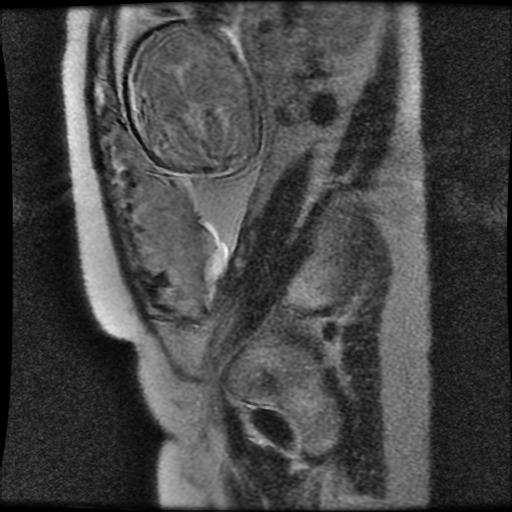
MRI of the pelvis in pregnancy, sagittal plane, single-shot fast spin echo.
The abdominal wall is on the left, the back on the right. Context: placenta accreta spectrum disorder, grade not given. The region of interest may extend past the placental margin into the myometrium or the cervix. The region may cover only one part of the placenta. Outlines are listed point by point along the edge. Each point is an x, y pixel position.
- The region of interest for placenta accreta spans about 45% of the picture's height.
Position of the region of interest for placenta accreta: outline 113,90 116,115 135,152 184,191 209,228 213,245 202,271 206,311 199,316 159,312 125,253 104,153.